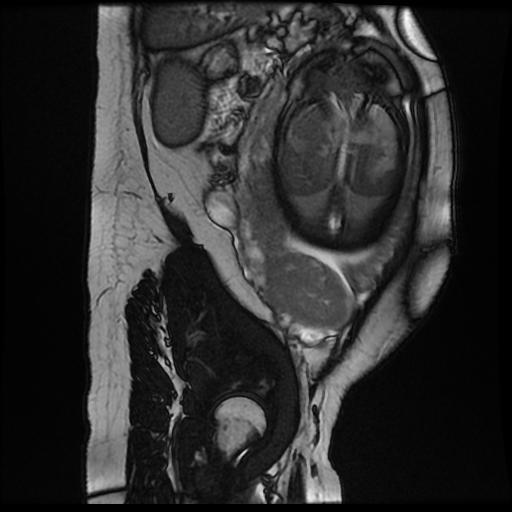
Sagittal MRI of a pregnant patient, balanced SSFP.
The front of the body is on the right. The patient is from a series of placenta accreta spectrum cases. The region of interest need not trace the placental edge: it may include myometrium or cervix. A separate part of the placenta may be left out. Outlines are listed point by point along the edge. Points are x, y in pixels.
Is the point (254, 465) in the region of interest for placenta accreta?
No, it lies outside the region.
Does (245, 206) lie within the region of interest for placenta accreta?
Yes, it lies within the region.
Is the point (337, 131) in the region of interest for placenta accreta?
No.
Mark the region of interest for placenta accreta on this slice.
Region of interest for placenta accreta: outline 273,83 245,131 239,176 211,185 203,208 234,238 250,280 283,331 318,343 342,328 352,309 328,269 288,249 271,167 271,137 285,87.